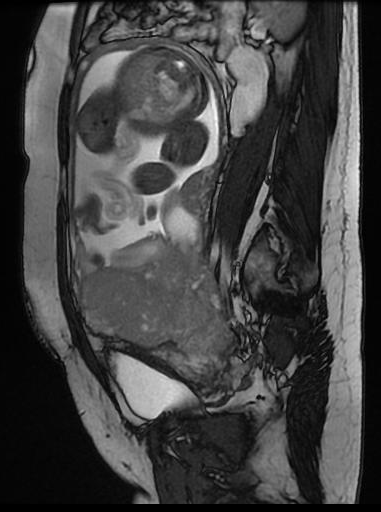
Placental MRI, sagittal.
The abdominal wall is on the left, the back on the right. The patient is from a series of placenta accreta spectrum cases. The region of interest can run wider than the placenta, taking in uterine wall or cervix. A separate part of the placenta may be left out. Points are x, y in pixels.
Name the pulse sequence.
Balanced steady-state free precession.
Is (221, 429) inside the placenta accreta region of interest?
No.
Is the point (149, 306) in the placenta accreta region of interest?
Yes.